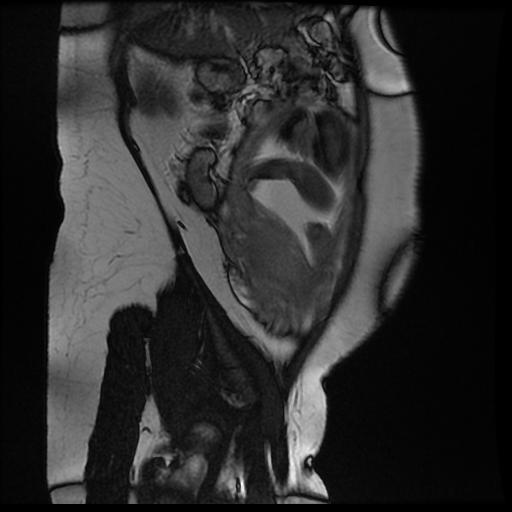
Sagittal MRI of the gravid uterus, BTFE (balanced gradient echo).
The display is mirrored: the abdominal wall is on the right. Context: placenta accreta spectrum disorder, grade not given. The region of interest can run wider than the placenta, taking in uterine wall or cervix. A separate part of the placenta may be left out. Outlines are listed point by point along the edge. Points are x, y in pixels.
Position of the region of interest for placenta accreta: outline 228,187 220,245 254,294 262,320 276,331 299,330 314,318 316,286 296,245 289,231.
- At its thickest the region measures about 40% of its long extent.